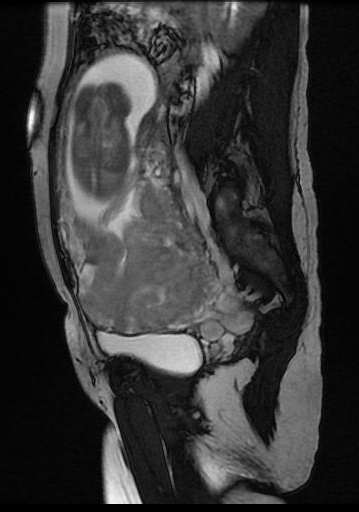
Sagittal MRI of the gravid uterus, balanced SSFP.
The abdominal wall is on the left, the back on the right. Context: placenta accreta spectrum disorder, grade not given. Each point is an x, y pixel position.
Position of the paraspinal muscle: (271, 48).
Position of the fetal trunk: (102, 101) and (102, 170).
Position of the placenta: (119, 305).
Position of the maternal bladder: (180, 357).
Position of the subcutaneous fat: (295, 398) and (289, 449).
Position of the hip or thigh muscle: (156, 442).